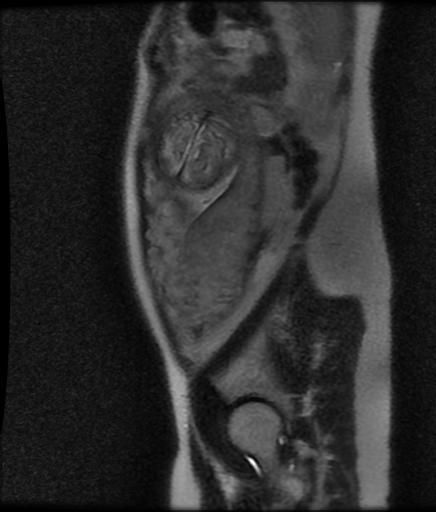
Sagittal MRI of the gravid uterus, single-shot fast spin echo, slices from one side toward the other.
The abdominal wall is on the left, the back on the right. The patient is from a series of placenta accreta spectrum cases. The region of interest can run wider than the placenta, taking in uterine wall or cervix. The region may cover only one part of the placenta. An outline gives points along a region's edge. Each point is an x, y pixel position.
Image 1: placenta accreta region of interest, outline 250,155 259,162 259,213 239,300 222,322 195,331 162,309 166,284 191,227 232,186.
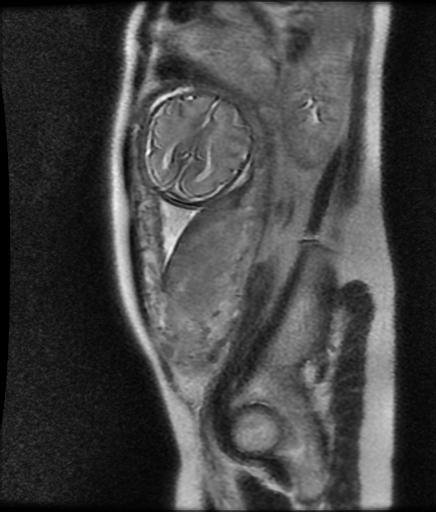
Image 2: region of interest, outline 258,178 268,179 265,219 244,302 215,358 188,370 159,348 150,330 166,274 194,215.
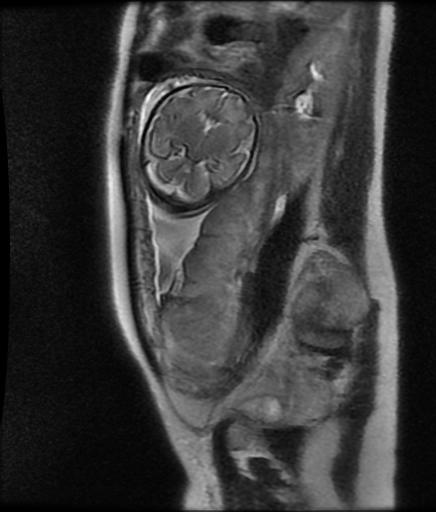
Image 3: region of interest, outline 267,164 275,167 272,207 255,263 239,370 221,394 191,394 167,376 159,355 167,300 182,298 187,258 201,240 202,221.
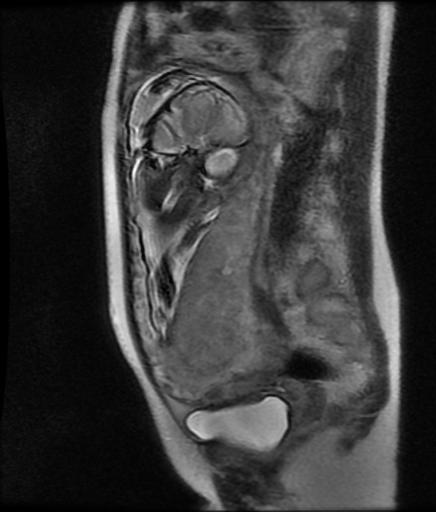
Image 4: region of interest, outline 264,179 250,297 280,342 282,365 261,391 237,401 201,405 178,399 164,386 163,354 194,254 221,212.
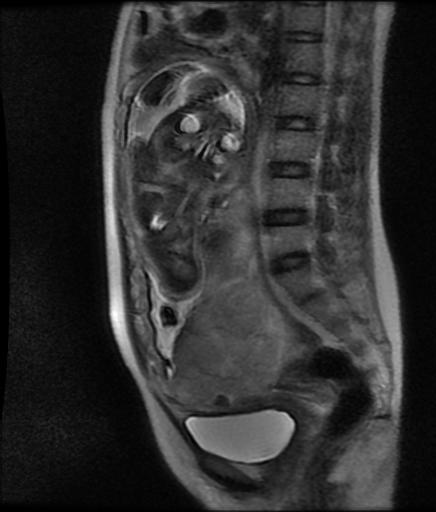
Image 5: region of interest, outline 244,186 253,193 268,293 291,322 316,334 298,365 308,378 329,379 334,390 328,413 319,418 287,403 198,412 174,401 175,341 206,279 236,263 242,246 233,198.
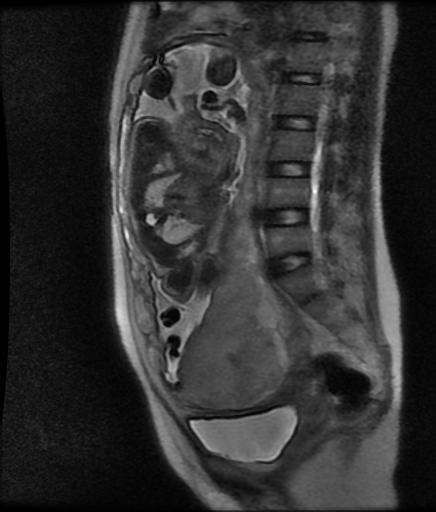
Image 6: region of interest, outline 250,173 256,175 260,253 270,283 308,332 304,361 288,393 264,404 187,406 179,392 184,351 228,266 226,238.
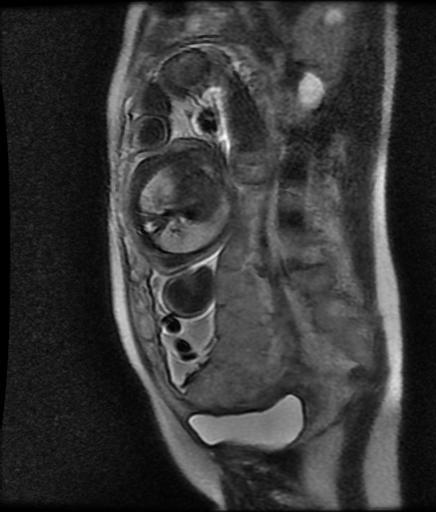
Image 7: region of interest, outline 245,190 267,197 263,232 291,311 296,372 267,409 208,412 187,404 185,391 218,341 215,281 245,208.
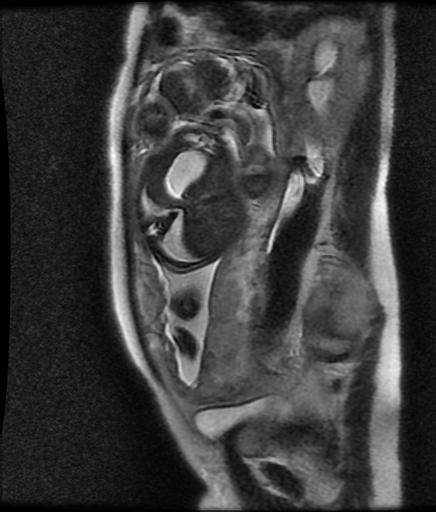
Image 8: region of interest, outline 277,206 257,314 256,385 238,400 194,402 212,322 211,295 217,273 242,243 253,217.